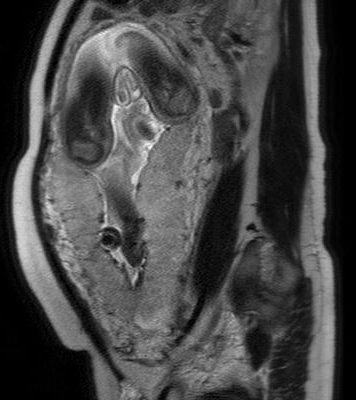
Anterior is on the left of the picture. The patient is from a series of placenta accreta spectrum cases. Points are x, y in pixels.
MRI of the pelvis in pregnancy, sagittal plane, single-shot turbo spin echo.
Maternal bowel: (212, 25).
Amniotic fluid: (105, 45).
Paraspinal muscle: (282, 173).
Placenta: (61, 192) and (117, 302).
Iliopsoas muscle: (215, 253).
Subcutaneous fat: (41, 272).
Hip bone: (258, 340).